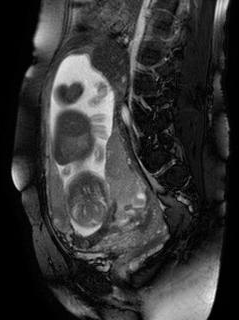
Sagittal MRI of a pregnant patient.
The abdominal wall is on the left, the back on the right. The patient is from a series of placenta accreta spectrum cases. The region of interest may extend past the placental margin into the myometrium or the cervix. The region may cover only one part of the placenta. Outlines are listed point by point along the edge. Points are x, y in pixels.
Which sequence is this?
BTFE (balanced gradient echo).
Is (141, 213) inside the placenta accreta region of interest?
Yes, it lies within the region.
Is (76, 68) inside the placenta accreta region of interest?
No, it lies outside the region.
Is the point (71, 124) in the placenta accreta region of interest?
No, it lies outside the region.
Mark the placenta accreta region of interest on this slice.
Placenta accreta region of interest: outline (121, 125) (127, 129) (135, 158) (156, 198) (167, 240) (122, 253) (71, 250) (60, 241) (49, 219) (45, 154) (51, 158) (61, 181) (63, 204) (70, 226) (79, 236) (88, 237) (99, 230) (113, 205) (105, 176) (105, 159) (108, 141).